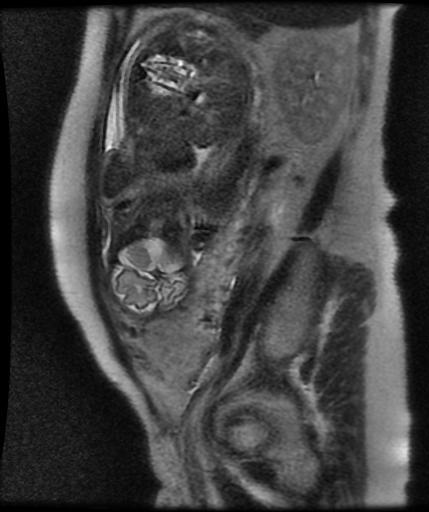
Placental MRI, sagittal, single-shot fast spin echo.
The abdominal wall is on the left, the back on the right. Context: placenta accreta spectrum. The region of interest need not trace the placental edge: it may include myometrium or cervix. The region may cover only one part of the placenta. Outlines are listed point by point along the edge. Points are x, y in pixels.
Placental region of interest: outline (252, 196) (215, 325) (186, 389) (149, 368) (127, 346) (138, 324) (172, 313) (185, 301) (196, 284) (199, 264).
The region spans about 40% of the picture's height.